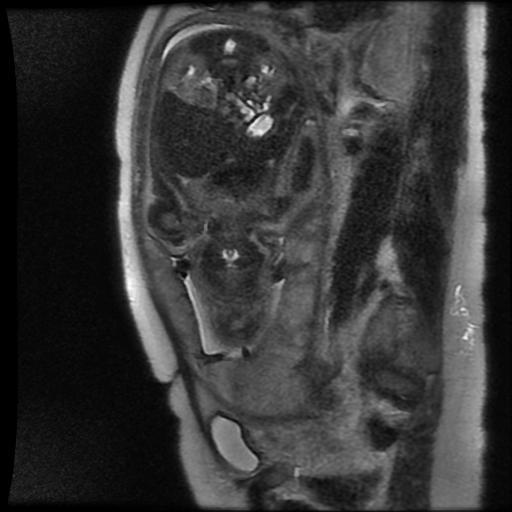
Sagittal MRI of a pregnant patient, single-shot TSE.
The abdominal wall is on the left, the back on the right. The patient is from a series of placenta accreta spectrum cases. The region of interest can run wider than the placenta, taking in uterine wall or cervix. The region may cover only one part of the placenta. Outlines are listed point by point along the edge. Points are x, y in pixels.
- The region of interest for placenta accreta fills about 5% of the picture.
Region of interest for placenta accreta: outline (324, 198) (317, 292) (303, 363) (312, 392) (312, 411) (292, 421) (252, 419) (217, 395) (185, 356) (152, 281) (142, 239) (153, 241) (190, 296) (203, 350) (214, 359) (246, 359) (257, 352) (273, 329) (282, 304) (291, 236) (302, 217).